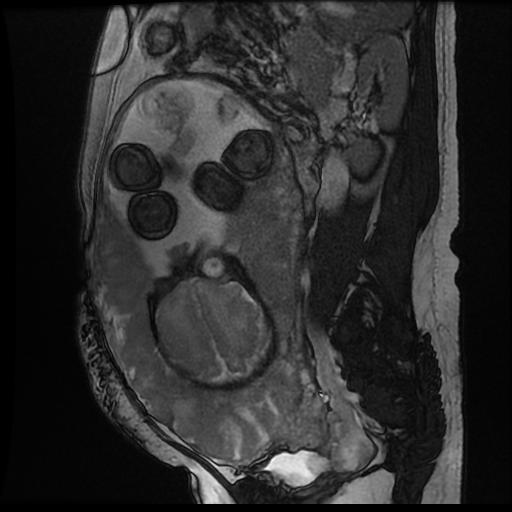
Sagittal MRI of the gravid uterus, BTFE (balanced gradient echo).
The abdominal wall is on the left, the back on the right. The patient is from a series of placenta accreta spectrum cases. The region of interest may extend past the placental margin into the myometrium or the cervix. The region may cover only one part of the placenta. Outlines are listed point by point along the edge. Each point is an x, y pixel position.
Region of interest for placenta accreta: outline 287,157 298,211 300,319 323,392 324,435 313,450 275,443 234,467 209,461 140,405 99,319 93,269 100,199 148,270 146,303 163,361 196,389 245,391 274,366 284,335 275,305 232,234 234,216 258,181.
From top to bottom the region covers roughly 60% of the picture.